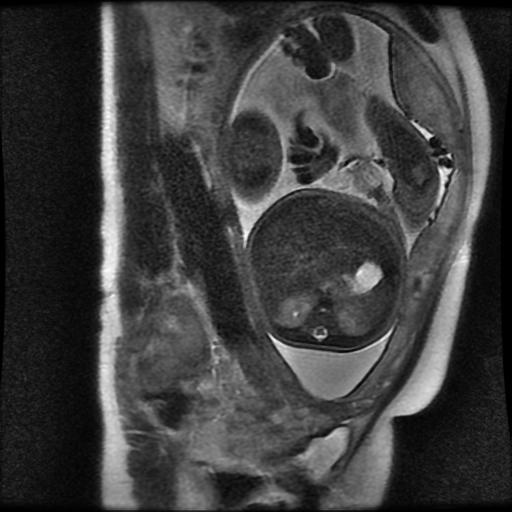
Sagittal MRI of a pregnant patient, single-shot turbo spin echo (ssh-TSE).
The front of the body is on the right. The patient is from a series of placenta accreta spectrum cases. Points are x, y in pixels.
Placenta: (402, 47).
Fetal limb: (400, 145).
Iliopsoas muscle: (204, 246) and (224, 293).
Amniotic fluid: (333, 372).